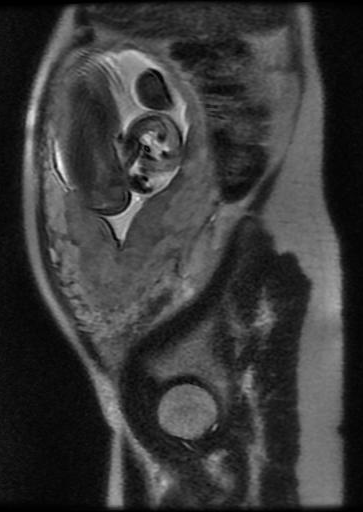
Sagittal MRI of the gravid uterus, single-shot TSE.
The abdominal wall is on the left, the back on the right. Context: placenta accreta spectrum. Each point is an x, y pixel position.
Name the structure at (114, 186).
Fetal limb.
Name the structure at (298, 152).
Subcutaneous fat.
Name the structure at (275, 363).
Gluteal muscle.
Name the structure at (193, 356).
Hip bone.
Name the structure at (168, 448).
Hip or thigh muscle.